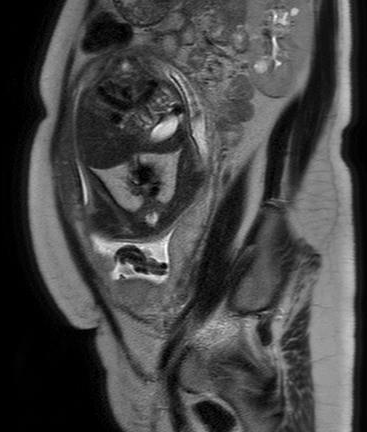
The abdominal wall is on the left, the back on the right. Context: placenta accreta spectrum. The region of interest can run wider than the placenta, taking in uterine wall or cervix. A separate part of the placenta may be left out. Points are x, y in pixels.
Sagittal MRI of a pregnant patient, single-shot fast spin echo.
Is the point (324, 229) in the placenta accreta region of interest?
No, it lies outside the region.
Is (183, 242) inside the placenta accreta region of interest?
Yes.